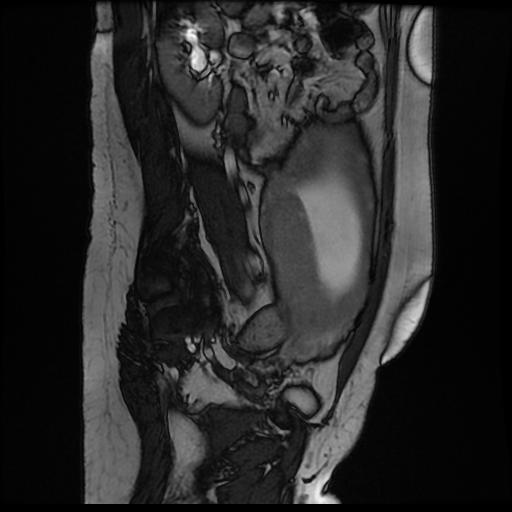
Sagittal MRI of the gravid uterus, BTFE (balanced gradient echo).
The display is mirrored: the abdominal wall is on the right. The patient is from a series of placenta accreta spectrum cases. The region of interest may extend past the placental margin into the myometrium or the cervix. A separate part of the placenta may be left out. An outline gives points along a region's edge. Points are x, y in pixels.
The placental region of interest takes up about 4% of the picture's area. From top to bottom the region covers roughly 35% of the picture.
Placental region of interest: outline 268,184 259,216 278,310 296,356 306,361 320,358 334,350 353,326 370,284 372,234 367,236 353,289 330,307 317,283 313,246 294,194.